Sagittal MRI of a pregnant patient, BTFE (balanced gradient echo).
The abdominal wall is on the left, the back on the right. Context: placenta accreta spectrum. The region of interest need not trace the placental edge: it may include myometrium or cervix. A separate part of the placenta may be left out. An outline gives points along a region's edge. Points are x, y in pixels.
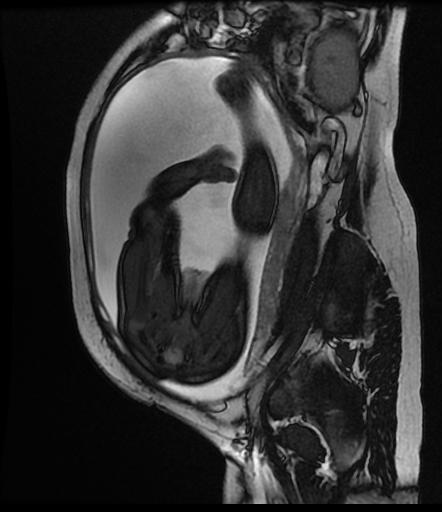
Region of interest for placenta accreta: outline 284,117 303,139 307,162 305,200 294,234 287,268 280,282 272,331 254,365 245,370 258,329 258,303 266,260 274,236 278,211 292,169 293,150 287,137.
From top to bottom the region covers roughly 50% of the picture. It is at most about 10% as thick as it is long.